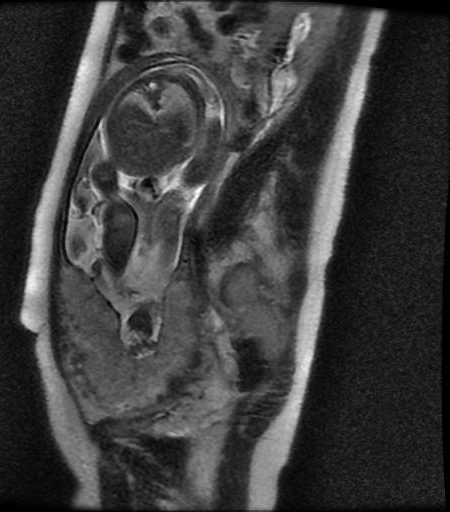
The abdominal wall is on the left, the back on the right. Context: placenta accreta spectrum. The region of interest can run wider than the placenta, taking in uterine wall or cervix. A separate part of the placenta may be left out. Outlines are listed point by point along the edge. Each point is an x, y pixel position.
Sagittal MRI of a pregnant patient, single-shot turbo spin echo.
Placenta accreta region of interest: outline (199, 236) (216, 371) (170, 411) (142, 415) (110, 407) (86, 391) (64, 357) (56, 308) (63, 267) (104, 293) (125, 348) (134, 356) (150, 355) (163, 338) (173, 283).
Measurements: From top to bottom the region covers roughly 35% of the picture.